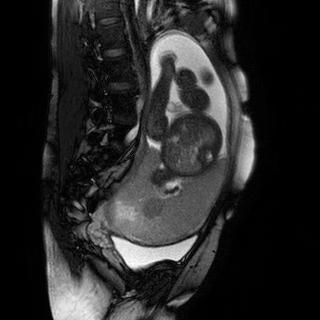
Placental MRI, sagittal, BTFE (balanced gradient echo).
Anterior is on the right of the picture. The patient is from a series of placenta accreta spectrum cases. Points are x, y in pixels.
{"paraspinal muscle": "(84, 92)", "maternal vertebral body": "(121, 104)", "amniotic fluid": "(174, 108)", "fetal trunk": "(200, 136) and (177, 158)", "placenta": "(154, 207)", "subcutaneous fat": "(81, 299)"}